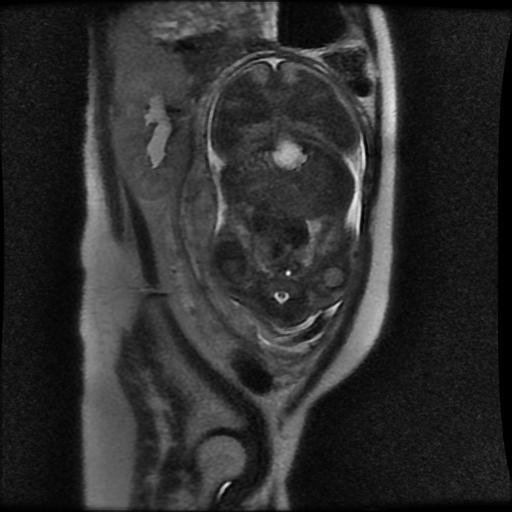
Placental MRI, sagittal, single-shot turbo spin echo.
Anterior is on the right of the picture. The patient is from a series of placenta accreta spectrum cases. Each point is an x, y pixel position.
{"maternal bowel": "(314, 33)", "maternal kidney": "(129, 130)", "myometrium": "(198, 154)", "fetal trunk": "(291, 231)", "femoral head": "(224, 458)"}